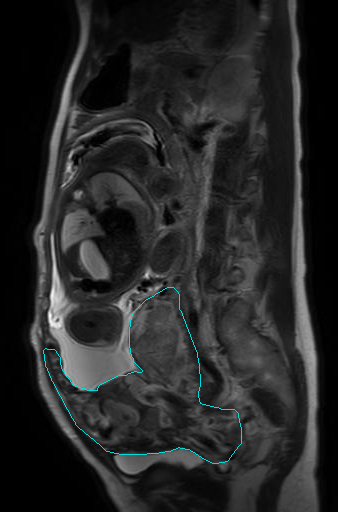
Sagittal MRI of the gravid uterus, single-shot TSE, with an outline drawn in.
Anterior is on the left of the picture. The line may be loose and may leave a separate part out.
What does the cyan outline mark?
The placental region of interest. It fills about 9% of the picture.